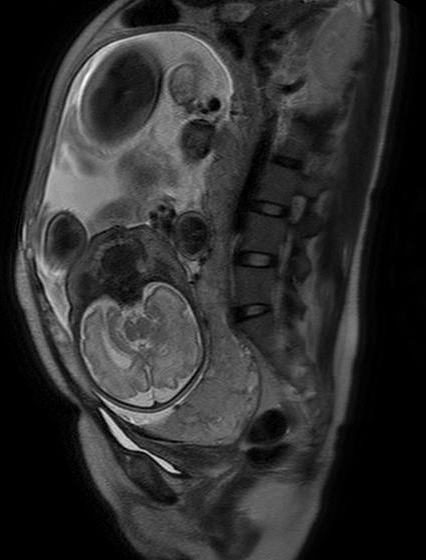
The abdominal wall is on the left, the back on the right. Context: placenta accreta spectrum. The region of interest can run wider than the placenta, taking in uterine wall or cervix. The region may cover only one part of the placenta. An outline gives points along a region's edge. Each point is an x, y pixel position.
Placental MRI, sagittal, single-shot turbo spin echo (ssh-TSE).
- The region of interest for placenta accreta takes up about 1% of the picture's area.
- At its thickest the region measures about 10% of its long extent.
Position of the region of interest for placenta accreta: outline 39,286 50,316 85,368 89,389 99,400 85,392 73,379 63,362 38,303.